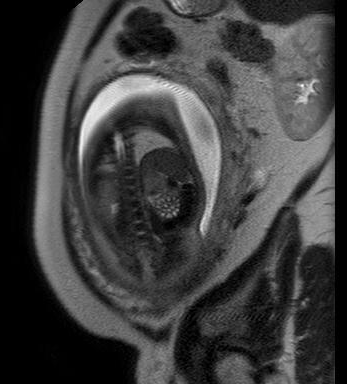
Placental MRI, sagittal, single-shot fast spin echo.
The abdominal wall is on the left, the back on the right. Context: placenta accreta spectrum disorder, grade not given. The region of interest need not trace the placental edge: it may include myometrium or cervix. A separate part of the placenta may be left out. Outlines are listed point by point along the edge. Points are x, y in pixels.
{"region of interest for placenta accreta": "outline 162,60 185,62 205,73 224,91 239,111 241,118 250,177 235,211 220,258 208,266 206,241 223,164 220,130 210,109 189,86 182,81 148,69"}
The region spans about 55% of the picture's height.